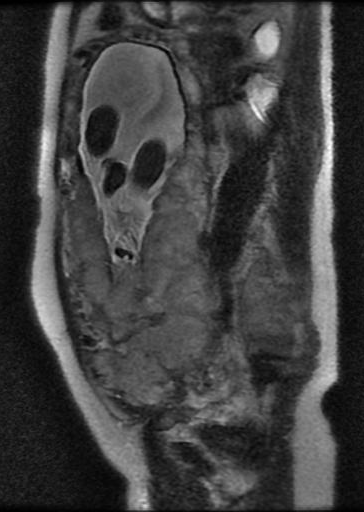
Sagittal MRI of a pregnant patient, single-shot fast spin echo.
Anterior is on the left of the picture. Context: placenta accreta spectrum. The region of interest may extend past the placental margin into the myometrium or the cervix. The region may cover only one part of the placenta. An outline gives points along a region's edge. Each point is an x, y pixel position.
Position of the placenta accreta region of interest: outline (194, 141) (204, 182) (197, 243) (214, 280) (212, 319) (225, 341) (187, 402) (169, 413) (132, 402) (96, 365) (67, 253) (69, 185) (74, 158) (99, 208) (108, 264) (116, 277) (126, 277) (139, 267) (154, 201) (185, 142).
From top to bottom the region covers roughly 55% of the picture. It fills about 14% of the picture.